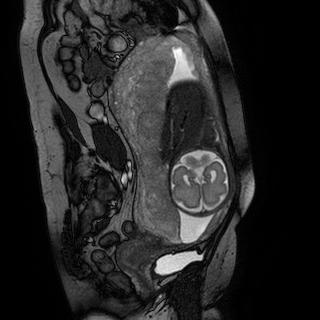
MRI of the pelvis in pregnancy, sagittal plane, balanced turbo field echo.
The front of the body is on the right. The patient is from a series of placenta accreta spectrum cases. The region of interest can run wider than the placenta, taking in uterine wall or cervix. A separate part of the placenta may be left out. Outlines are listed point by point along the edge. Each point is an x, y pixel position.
The placenta accreta region of interest is at most about 25% as thick as it is long. It fills about 9% of the picture.
{"placenta accreta region of interest": "outline 158,36 130,50 109,86 108,107 132,151 136,169 134,220 150,238 117,246 117,265 125,274 148,258 171,252 182,244 179,215 168,195 165,169 157,150 164,86 173,67 172,52"}